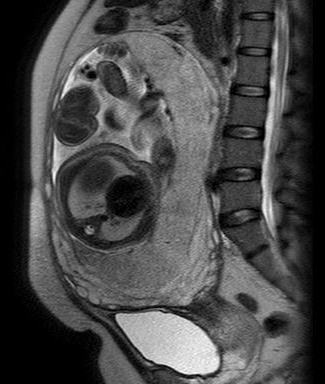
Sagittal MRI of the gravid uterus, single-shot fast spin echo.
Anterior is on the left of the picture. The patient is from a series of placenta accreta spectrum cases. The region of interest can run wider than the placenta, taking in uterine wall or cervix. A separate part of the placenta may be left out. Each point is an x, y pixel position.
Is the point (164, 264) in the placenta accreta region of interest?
Yes.
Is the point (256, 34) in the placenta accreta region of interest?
No.